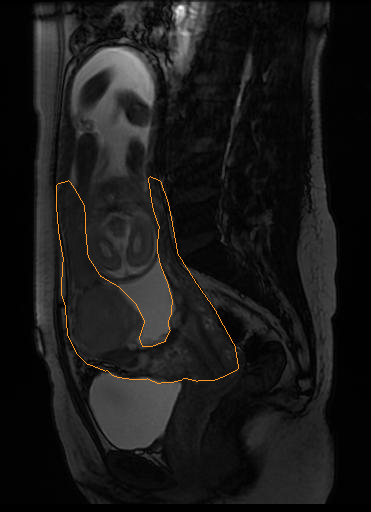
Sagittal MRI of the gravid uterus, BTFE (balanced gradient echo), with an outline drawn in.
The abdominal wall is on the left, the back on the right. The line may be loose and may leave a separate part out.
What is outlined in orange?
The placental region of interest. It takes up about 8% of the picture's area. It spans about 40% of the picture's height.